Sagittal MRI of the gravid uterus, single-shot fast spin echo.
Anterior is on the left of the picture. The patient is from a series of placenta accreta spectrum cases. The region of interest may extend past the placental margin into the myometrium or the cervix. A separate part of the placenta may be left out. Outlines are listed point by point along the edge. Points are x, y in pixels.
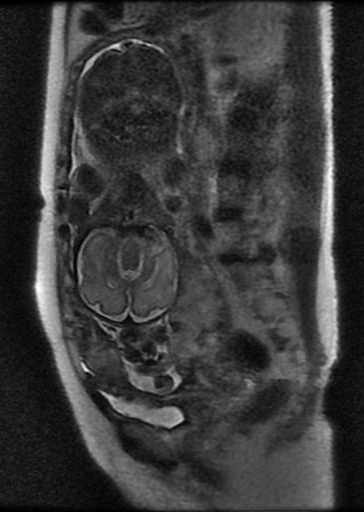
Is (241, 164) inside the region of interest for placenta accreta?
No, it is outside.
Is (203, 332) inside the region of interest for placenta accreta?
Yes, it lies within the region.
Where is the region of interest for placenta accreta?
Region of interest for placenta accreta: outline 185,214 227,309 223,346 229,367 243,379 244,390 240,397 207,395 197,404 148,406 129,402 100,388 72,337 62,303 64,251 77,292 108,337 128,380 136,389 164,395 180,381 168,315 178,284 180,224.